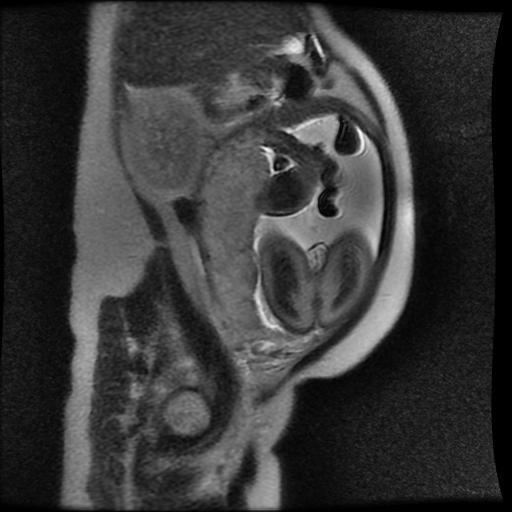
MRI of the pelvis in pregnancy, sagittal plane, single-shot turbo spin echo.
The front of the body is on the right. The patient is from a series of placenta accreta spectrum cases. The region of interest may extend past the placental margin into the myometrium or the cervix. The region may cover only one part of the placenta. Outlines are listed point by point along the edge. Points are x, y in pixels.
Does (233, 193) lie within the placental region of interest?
Yes, it lies within the region.
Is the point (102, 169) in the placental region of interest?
No, it lies outside the region.
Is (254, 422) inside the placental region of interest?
No, it is outside.
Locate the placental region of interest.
Placental region of interest: outline (247, 129) (223, 140) (205, 158) (197, 184) (197, 228) (234, 354) (246, 363) (274, 365) (311, 336) (275, 335) (256, 318) (255, 267) (249, 238) (255, 221) (254, 191) (265, 178) (267, 158).